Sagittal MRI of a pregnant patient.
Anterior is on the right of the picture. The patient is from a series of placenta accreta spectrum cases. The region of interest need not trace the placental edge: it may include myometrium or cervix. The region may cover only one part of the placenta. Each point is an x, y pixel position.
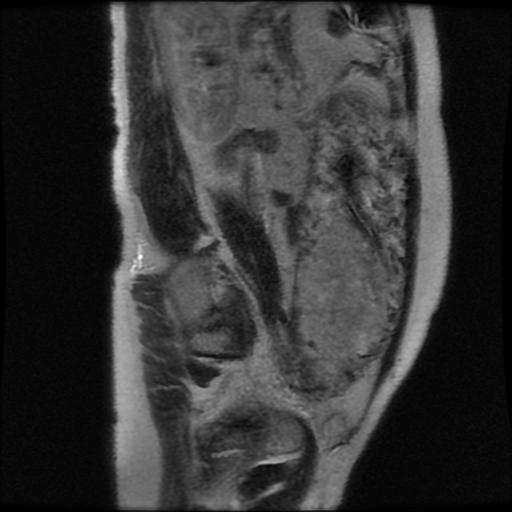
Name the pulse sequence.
Single-shot turbo spin echo (ssh-TSE).
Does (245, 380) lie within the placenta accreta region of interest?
No, it is outside.
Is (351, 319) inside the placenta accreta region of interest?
Yes, it lies within the region.
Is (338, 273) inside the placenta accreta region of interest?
Yes, it lies within the region.